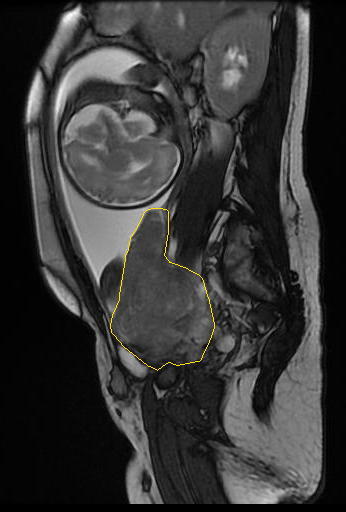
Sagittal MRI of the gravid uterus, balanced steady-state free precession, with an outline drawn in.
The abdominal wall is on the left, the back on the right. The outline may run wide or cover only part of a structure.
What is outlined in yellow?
The placenta accreta region of interest. From top to bottom the region covers roughly 30% of the picture. It fills about 6% of the picture.